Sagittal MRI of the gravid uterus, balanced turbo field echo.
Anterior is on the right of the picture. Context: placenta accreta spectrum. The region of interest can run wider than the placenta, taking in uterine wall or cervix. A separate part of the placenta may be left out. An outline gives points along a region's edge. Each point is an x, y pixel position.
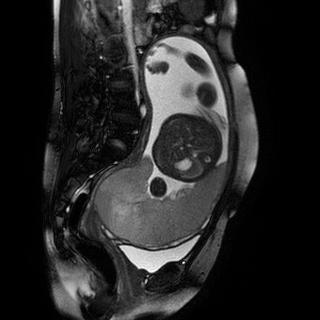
- The placental region of interest spans about 30% of the picture's height.
Placental region of interest: outline (147, 156) (122, 161) (98, 180) (81, 227) (89, 237) (160, 249) (196, 235) (205, 226) (226, 180) (227, 164) (208, 174) (190, 194) (158, 202) (146, 197) (151, 173).